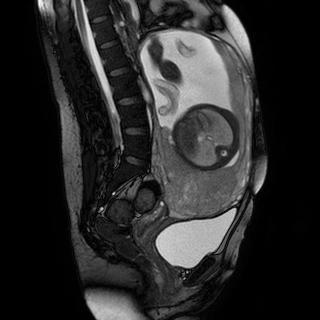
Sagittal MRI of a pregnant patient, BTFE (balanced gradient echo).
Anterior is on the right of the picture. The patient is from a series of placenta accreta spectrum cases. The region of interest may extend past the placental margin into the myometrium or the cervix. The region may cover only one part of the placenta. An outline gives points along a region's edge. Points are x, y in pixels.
- At its thickest the placental region of interest measures about 35% of its long extent.
Placental region of interest: outline 163,125 153,128 151,151 151,169 162,199 139,220 133,235 140,244 171,224 212,217 235,205 248,175 246,157 221,171 202,172 187,167 169,142.